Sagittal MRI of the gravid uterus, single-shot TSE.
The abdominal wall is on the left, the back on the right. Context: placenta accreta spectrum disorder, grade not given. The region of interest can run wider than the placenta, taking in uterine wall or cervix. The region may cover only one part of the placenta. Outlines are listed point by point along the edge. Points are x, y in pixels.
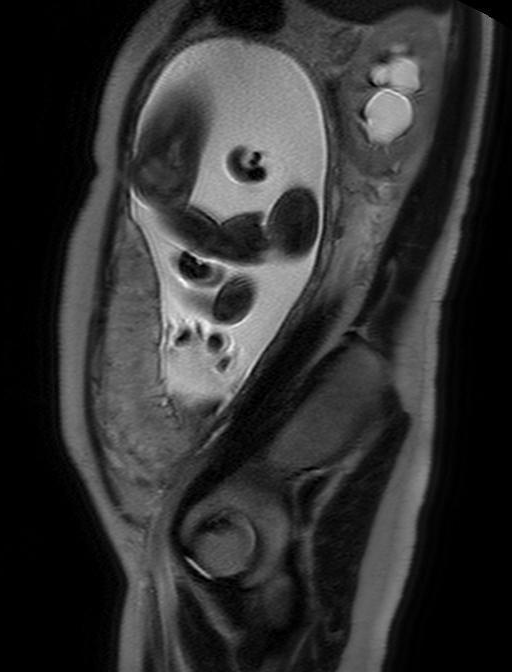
- The region of interest for placenta accreta fills about 5% of the picture.
Region of interest for placenta accreta: outline 124,205 151,271 164,396 181,418 207,417 172,473 154,483 123,468 93,406 105,277.